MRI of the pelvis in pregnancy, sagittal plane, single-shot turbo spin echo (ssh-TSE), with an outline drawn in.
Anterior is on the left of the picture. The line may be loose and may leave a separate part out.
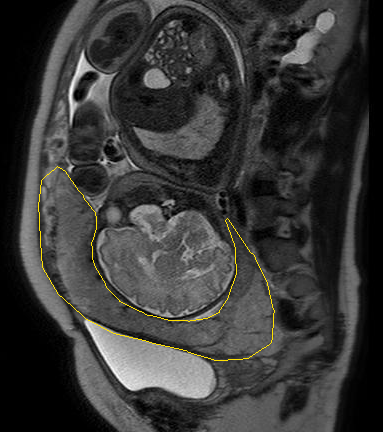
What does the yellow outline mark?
The region of interest for placenta accreta. It takes up about 8% of the picture's area.